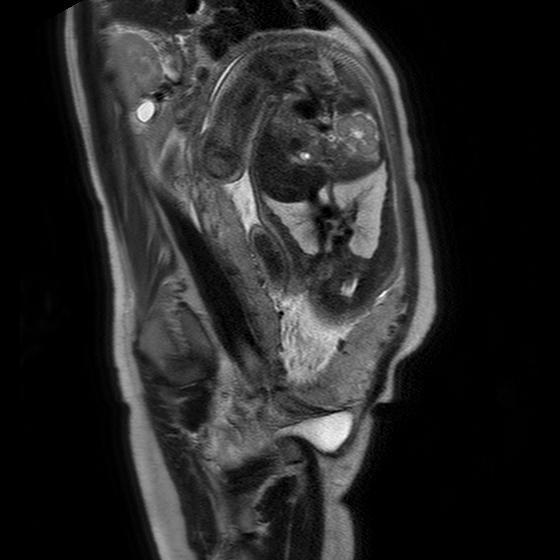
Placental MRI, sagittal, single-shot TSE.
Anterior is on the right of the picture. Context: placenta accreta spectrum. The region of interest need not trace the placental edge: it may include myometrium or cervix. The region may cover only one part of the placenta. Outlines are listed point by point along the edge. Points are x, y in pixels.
Placenta accreta region of interest: outline 209,188 197,192 199,216 243,300 253,332 265,353 273,397 303,415 352,406 365,394 399,328 405,303 404,284 355,325 316,379 282,388 276,369 278,331 273,307 265,287 251,269 229,200.
From top to bottom the region covers roughly 40% of the picture.